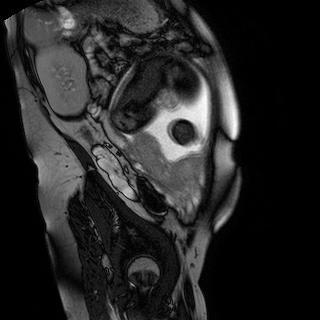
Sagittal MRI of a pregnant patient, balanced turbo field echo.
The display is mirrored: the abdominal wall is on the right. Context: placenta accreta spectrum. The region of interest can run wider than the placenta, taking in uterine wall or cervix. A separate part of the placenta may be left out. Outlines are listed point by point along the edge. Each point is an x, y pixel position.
- The region of interest for placenta accreta fills about 4% of the picture.
- It spans about 30% of the picture's height.
Position of the region of interest for placenta accreta: outline (148, 134) (138, 134) (133, 138) (126, 148) (128, 158) (135, 171) (148, 179) (159, 193) (166, 195) (166, 200) (181, 222) (188, 223) (197, 209) (201, 195) (203, 153) (167, 162) (157, 143).